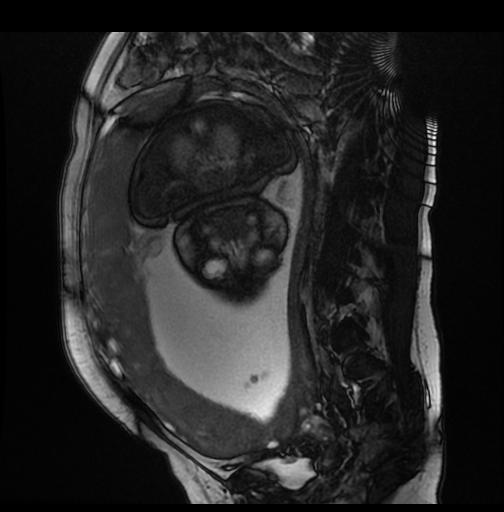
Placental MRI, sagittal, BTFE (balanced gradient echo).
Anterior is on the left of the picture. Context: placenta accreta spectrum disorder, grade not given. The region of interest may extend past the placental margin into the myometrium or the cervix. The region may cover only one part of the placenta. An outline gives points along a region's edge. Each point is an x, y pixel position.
The region of interest for placenta accreta fills about 7% of the picture. At its thickest the region measures about 15% of its long extent.
Region of interest for placenta accreta: outline (107, 118) (131, 131) (149, 130) (130, 175) (127, 239) (146, 326) (164, 365) (184, 385) (265, 423) (254, 443) (234, 454) (208, 457) (184, 443) (98, 357) (80, 258) (81, 206) (89, 158).